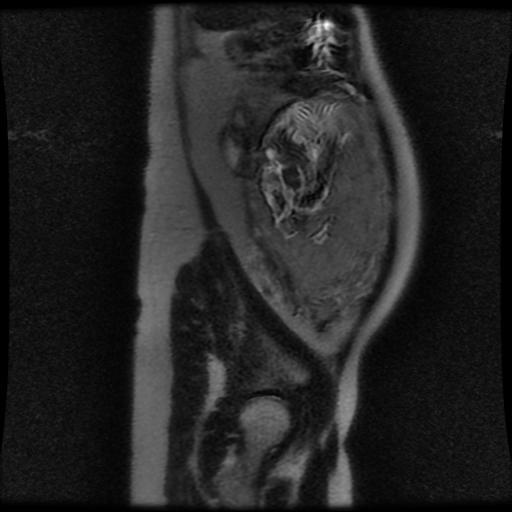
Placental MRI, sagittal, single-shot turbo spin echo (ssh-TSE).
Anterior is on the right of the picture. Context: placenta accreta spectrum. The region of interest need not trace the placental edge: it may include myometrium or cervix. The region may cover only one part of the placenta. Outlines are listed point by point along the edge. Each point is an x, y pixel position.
- The region of interest for placenta accreta fills about 5% of the picture.
Region of interest for placenta accreta: outline (361, 127) (352, 130) (342, 157) (341, 194) (329, 230) (307, 240) (281, 235) (262, 207) (250, 207) (267, 269) (288, 309) (308, 321) (327, 315) (376, 275) (390, 218) (380, 166).